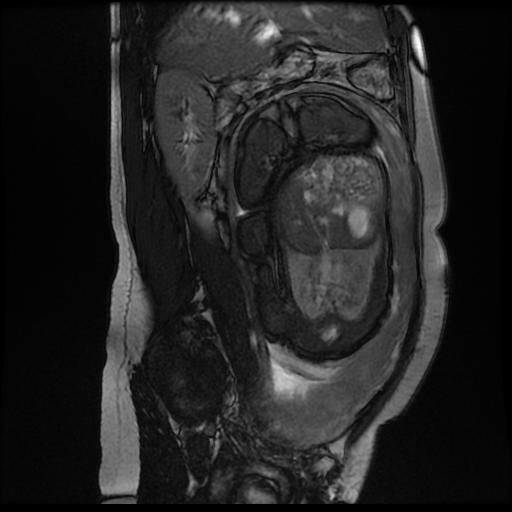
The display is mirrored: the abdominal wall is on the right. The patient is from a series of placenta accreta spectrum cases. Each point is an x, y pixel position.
MRI of the pelvis in pregnancy, sagittal plane, balanced steady-state free precession.
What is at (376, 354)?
Placenta.
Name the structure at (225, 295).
Iliopsoas muscle.
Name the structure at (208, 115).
Maternal kidney.
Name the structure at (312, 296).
Fetal trunk.
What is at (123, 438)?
Subcutaneous fat.